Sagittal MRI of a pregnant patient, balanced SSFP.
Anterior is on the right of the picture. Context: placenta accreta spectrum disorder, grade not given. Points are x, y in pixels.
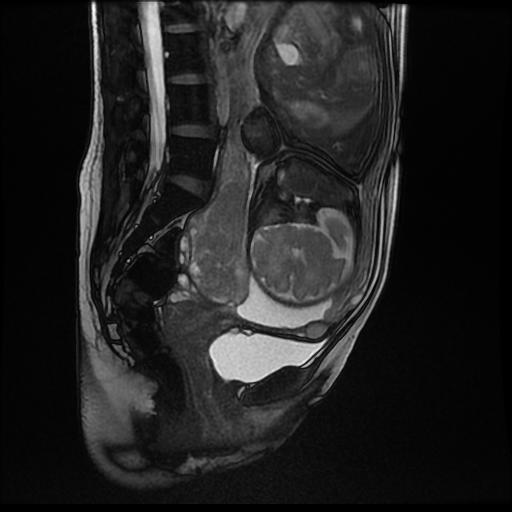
Position of the fetal trunk: (363, 82).
Position of the amniotic fluid: (334, 228).
Position of the rectum or sigmoid colon: (153, 274) and (151, 358).
Position of the fetal brain: (275, 277).